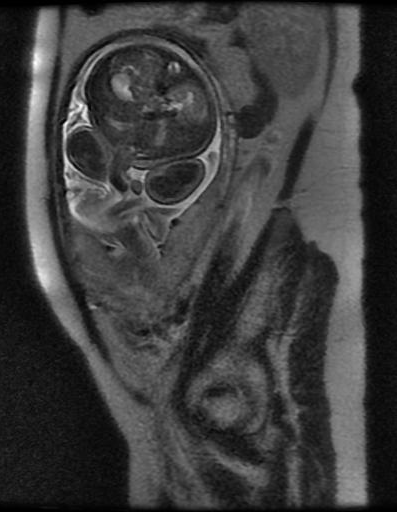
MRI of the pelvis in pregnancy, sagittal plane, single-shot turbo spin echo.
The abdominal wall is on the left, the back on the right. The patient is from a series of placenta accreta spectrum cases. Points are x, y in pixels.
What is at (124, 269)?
Placenta.
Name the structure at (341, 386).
Subcutaneous fat.
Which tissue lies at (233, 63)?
Maternal bowel.
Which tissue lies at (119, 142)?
Fetal limb.
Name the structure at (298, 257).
Hip bone.